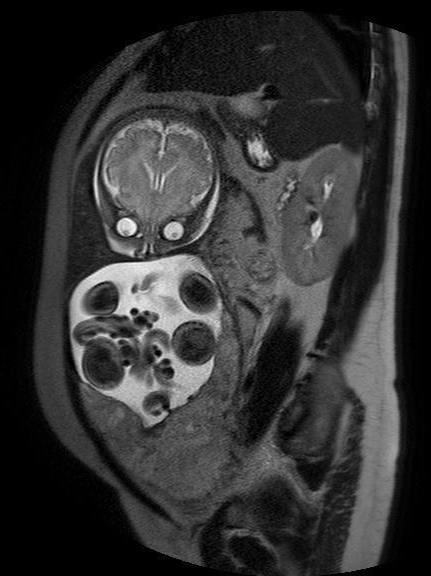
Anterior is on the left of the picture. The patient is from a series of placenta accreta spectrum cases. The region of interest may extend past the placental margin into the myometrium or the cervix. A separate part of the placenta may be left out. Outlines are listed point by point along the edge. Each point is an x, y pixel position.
Sagittal MRI of a pregnant patient, single-shot turbo spin echo.
{"placenta accreta region of interest": "outline 226,305 233,315 242,374 234,392 234,463 210,506 182,508 137,479 111,449 81,402 78,379 126,406 147,427 158,426 210,380"}
The region takes up about 5% of the picture's area. It spans about 35% of the picture's height.